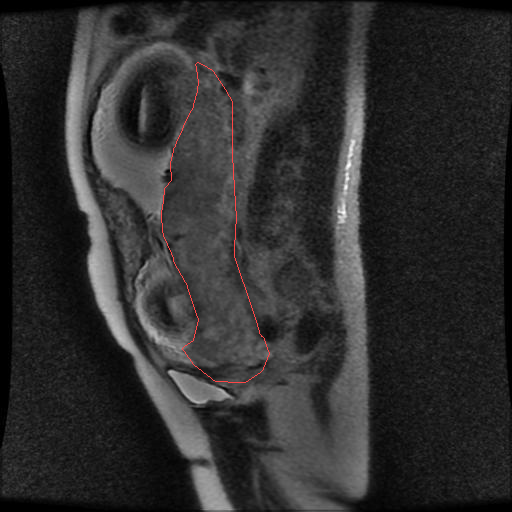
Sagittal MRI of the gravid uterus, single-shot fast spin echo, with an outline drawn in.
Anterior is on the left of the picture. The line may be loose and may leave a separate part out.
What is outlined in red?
The region of interest for placenta accreta. It spans about 60% of the picture's height.